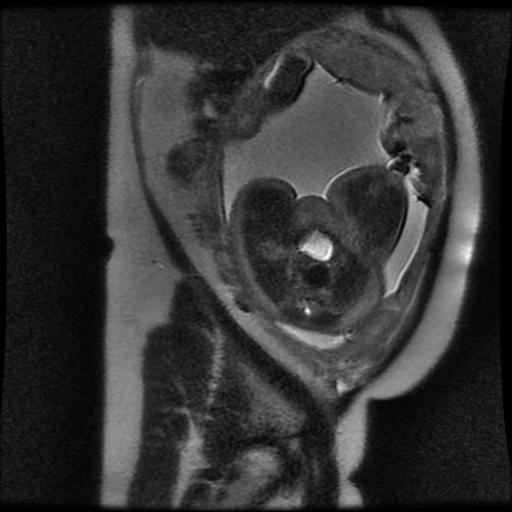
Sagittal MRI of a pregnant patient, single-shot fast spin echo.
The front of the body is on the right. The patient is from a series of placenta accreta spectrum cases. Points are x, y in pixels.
Placenta: (352, 59).
Fetal limb: (290, 84).
Amniotic fluid: (267, 163).
Subcutaneous fat: (145, 305).
Hip or thigh muscle: (315, 436).